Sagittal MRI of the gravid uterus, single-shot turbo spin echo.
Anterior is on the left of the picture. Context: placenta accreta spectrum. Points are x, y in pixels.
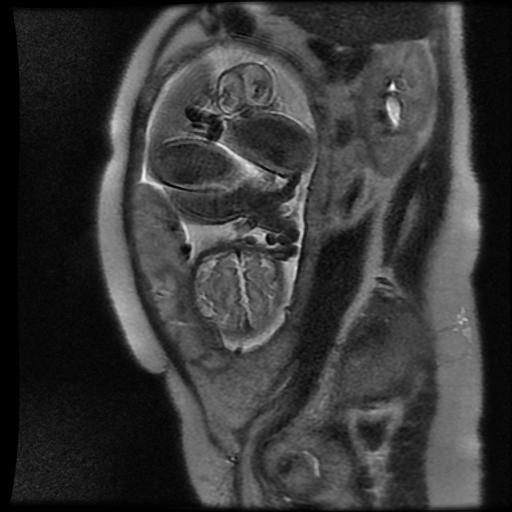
Position of the maternal bowel: (241, 28) and (348, 165).
Position of the fetal limb: (275, 140).
Position of the subcutaneous fat: (461, 222) and (211, 468).
Position of the placenta: (208, 342).
Position of the gluteal muscle: (406, 464).